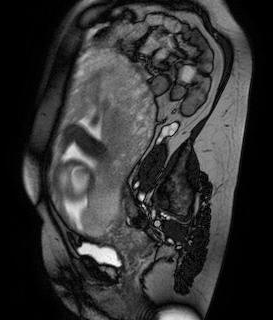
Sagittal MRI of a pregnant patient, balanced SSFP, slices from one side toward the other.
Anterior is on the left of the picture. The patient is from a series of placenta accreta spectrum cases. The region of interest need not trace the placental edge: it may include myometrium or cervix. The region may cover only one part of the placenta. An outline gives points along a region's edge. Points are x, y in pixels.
Image 1: placenta accreta region of interest, outline 89,47 121,53 147,81 155,109 151,136 124,184 120,228 100,236 88,236 81,216 89,205 97,163 109,157 103,130 106,102 97,99 75,118 66,109 76,60 83,48.
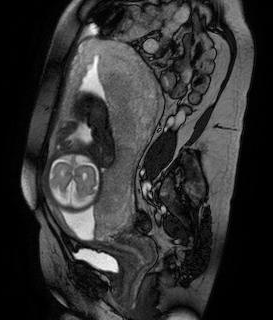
Image 2: region of interest, outline 114,40 140,55 164,98 151,140 135,170 137,213 132,225 152,238 156,248 151,267 136,276 117,255 94,246 94,204 103,188 102,175 115,165 117,154 108,98 99,72 100,51.
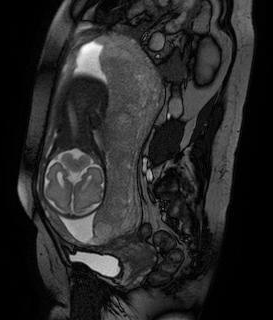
Image 3: region of interest, outline 116,34 131,37 143,47 163,81 165,96 138,159 141,210 133,237 114,248 91,249 86,248 94,234 109,177 102,133 109,112 111,82 101,55 104,45.
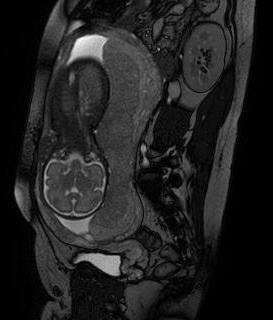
Image 4: region of interest, outline 128,30 154,59 161,86 135,157 141,226 128,237 81,245 80,239 105,200 110,184 111,164 97,136 112,92 104,62 105,44.
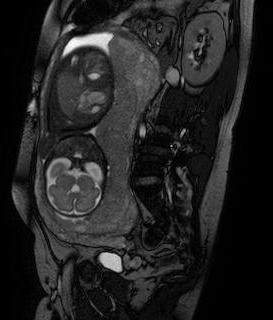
Image 5: region of interest, outline 122,25 155,53 160,81 139,123 130,156 129,181 138,215 124,247 107,249 61,237 95,211 107,189 109,168 97,128 116,102 109,42.
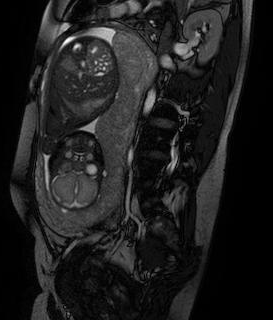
Image 6: region of interest, outline 117,22 141,35 155,54 158,66 152,85 145,90 135,133 126,153 123,195 119,205 84,235 69,236 57,232 59,218 62,214 90,208 100,197 103,176 107,177 108,166 96,133 96,122 110,109 122,82 112,45 119,27.
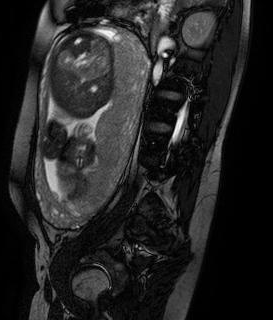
Image 7: region of interest, outline 121,26 131,30 141,41 150,58 150,74 134,147 129,155 125,174 107,202 86,222 69,203 89,194 89,170 97,171 99,145 96,129 99,120 112,109 114,101 117,74 114,40.
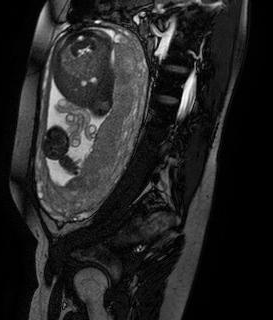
Image 8: region of interest, outline 123,26 135,34 148,69 145,112 130,162 100,207 92,214 81,220 57,221 39,203 34,184 34,169 40,158 43,172 50,183 58,187 66,185 81,173 95,149 104,122 114,108 115,42.
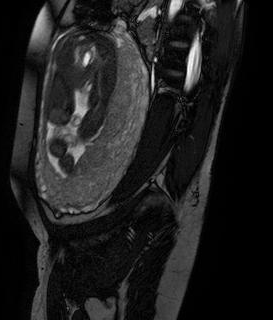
Image 9: region of interest, outline 123,28 138,45 149,72 148,108 135,153 119,182 101,202 81,212 60,213 40,199 37,174 46,160 58,177 66,178 104,133 120,83 116,40.
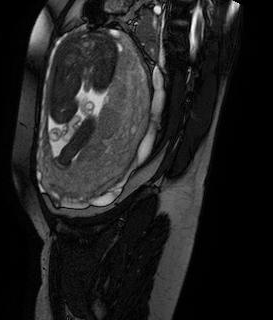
Image 10: region of interest, outline 125,34 141,53 149,73 148,123 130,163 102,195 83,203 64,199 49,190 50,160 57,170 64,171 91,140 117,71.
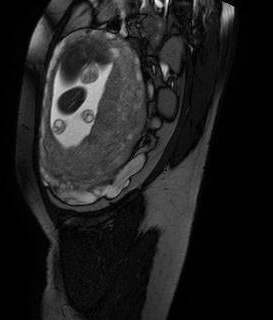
Image 11: region of interest, outline 125,41 132,46 142,73 146,94 143,131 126,164 109,182 91,190 68,187 47,168 47,128 63,150 87,137.